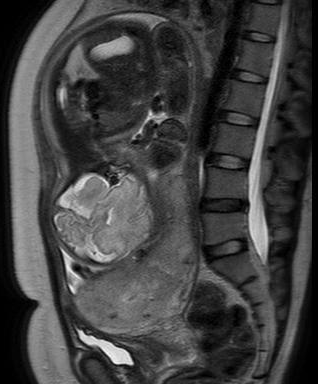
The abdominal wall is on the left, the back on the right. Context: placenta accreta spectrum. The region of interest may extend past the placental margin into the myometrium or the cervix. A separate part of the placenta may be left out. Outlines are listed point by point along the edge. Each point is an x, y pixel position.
Sagittal MRI of a pregnant patient, single-shot TSE.
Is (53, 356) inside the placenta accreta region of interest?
No, it is outside.
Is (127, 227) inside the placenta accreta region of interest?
No, it is outside.
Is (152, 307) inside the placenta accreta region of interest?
Yes.
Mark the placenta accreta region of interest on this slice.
Placenta accreta region of interest: outline 192,161 198,261 181,320 191,341 188,353 150,363 76,316 70,302 97,275 134,260 157,242 166,230 163,182.